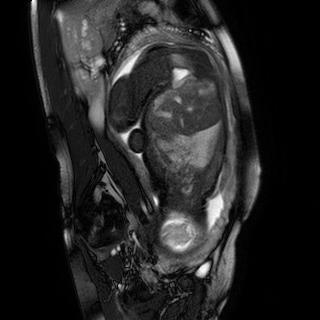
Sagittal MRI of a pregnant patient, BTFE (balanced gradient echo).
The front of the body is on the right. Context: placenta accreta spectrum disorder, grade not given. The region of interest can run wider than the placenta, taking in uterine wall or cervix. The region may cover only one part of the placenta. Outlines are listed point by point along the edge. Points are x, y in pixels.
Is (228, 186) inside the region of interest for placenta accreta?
Yes.
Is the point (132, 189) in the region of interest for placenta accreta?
No, it is outside.
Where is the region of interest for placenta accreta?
Region of interest for placenta accreta: outline (231, 130) (229, 138) (229, 155) (221, 185) (224, 195) (224, 205) (220, 218) (207, 244) (197, 252) (187, 256) (173, 257) (162, 254) (158, 249) (159, 262) (166, 268) (174, 268) (195, 263) (206, 255) (213, 247) (225, 226) (234, 194) (236, 179) (234, 135).